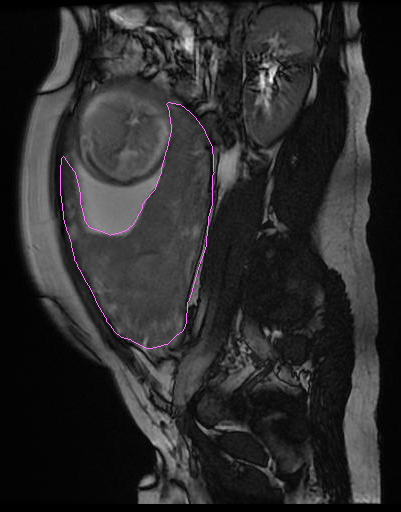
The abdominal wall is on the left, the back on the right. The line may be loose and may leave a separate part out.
Sagittal MRI of the gravid uterus, balanced SSFP, with an outline drawn in.
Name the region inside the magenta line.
The region of interest for placenta accreta. It spans about 45% of the picture's height.